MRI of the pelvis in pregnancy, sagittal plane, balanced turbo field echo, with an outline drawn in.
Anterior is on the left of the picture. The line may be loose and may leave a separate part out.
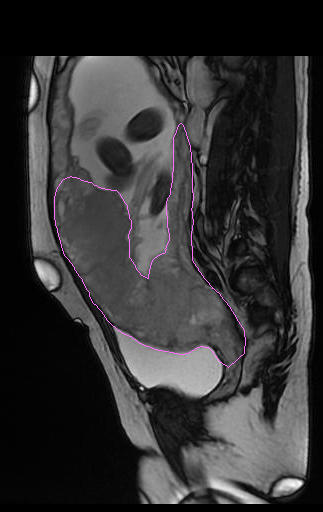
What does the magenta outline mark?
The region of interest for placenta accreta. It fills about 11% of the picture.